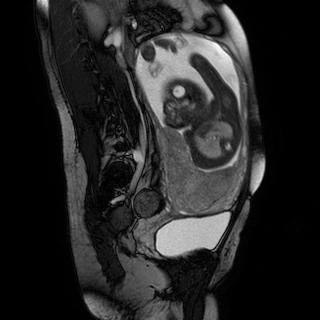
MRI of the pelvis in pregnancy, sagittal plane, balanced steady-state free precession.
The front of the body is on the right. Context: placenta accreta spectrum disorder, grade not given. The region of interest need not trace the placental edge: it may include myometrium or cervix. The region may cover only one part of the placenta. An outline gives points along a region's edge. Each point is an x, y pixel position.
The placenta accreta region of interest spans about 35% of the picture's height.
Position of the placenta accreta region of interest: outline 165,127 157,127 162,155 161,185 165,193 165,207 154,217 138,222 135,230 140,241 149,238 164,224 179,217 207,216 221,212 236,200 244,177 244,146 237,164 212,171 199,171 190,160 181,135.